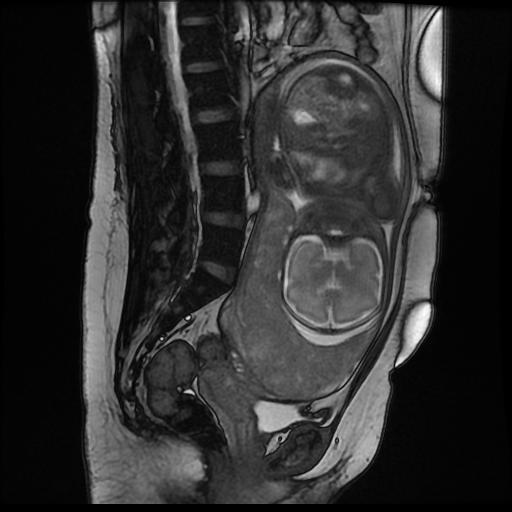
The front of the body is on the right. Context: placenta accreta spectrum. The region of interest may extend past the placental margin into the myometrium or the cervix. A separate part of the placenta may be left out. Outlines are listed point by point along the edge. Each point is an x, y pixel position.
MRI of the pelvis in pregnancy, sagittal plane, balanced turbo field echo.
Region of interest for placenta accreta: outline 270,185 262,190 234,282 219,310 230,357 215,371 204,370 197,377 201,394 227,421 239,420 258,398 304,400 337,390 350,379 378,333 378,323 336,345 316,346 300,336 281,313 277,286 280,256 293,210.
The region spans about 45% of the picture's height.